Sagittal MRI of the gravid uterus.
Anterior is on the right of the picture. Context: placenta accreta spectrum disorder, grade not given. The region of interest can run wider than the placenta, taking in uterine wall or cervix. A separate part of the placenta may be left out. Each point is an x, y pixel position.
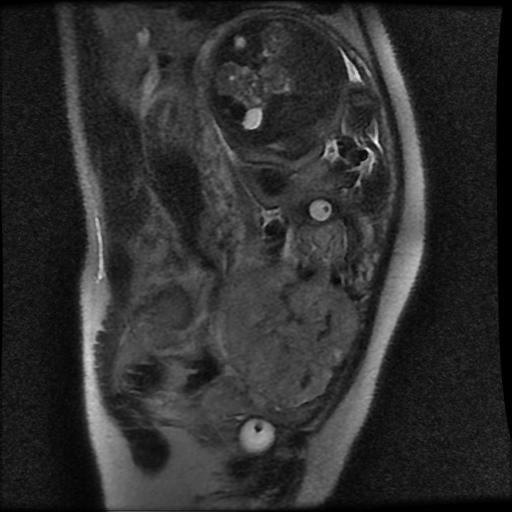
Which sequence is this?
Single-shot TSE.
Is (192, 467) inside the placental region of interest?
No, it is outside.
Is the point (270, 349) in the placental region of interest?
Yes, it is inside.